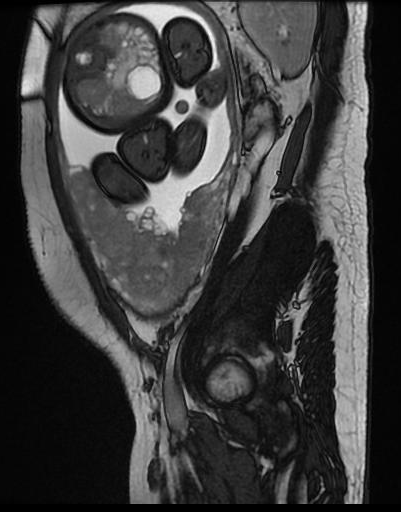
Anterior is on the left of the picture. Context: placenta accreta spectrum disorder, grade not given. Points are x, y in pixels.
MRI of the pelvis in pregnancy, sagittal plane, balanced SSFP.
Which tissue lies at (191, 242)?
Placenta.
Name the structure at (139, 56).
Fetal trunk.
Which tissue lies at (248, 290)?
Iliopsoas muscle.
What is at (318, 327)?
Gluteal muscle.
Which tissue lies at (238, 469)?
Hip or thigh muscle.